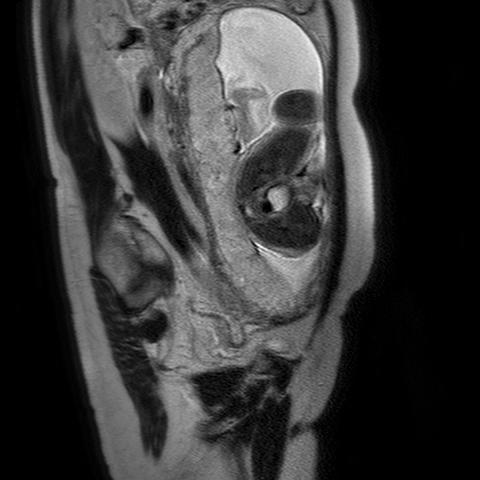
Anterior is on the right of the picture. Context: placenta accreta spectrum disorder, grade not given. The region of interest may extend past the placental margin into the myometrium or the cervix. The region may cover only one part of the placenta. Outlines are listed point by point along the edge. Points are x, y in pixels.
Sagittal MRI of a pregnant patient, single-shot turbo spin echo.
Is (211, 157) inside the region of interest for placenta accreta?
Yes, it is inside.
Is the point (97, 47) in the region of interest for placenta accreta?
No, it lies outside the region.
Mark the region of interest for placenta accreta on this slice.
Region of interest for placenta accreta: outline 213,10 185,25 163,69 179,168 199,204 213,264 228,294 270,324 286,325 298,318 297,304 262,266 229,214 226,177 237,149 214,70.